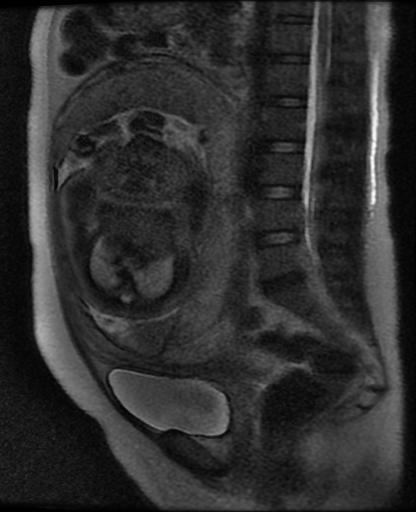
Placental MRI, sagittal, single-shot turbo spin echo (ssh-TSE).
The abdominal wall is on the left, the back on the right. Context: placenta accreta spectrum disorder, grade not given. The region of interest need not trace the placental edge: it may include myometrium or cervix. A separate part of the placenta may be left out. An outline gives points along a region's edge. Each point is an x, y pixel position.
{"placenta accreta region of interest": "outline (172, 57) (202, 70) (224, 87) (245, 121) (249, 241) (245, 337) (261, 348) (298, 354) (283, 380) (261, 395) (167, 375) (142, 364) (168, 351) (194, 296) (200, 270) (203, 218) (216, 160) (193, 125) (165, 111) (118, 111) (80, 130) (68, 158) (50, 170) (54, 132) (83, 83) (105, 68)"}
The region fills about 12% of the picture.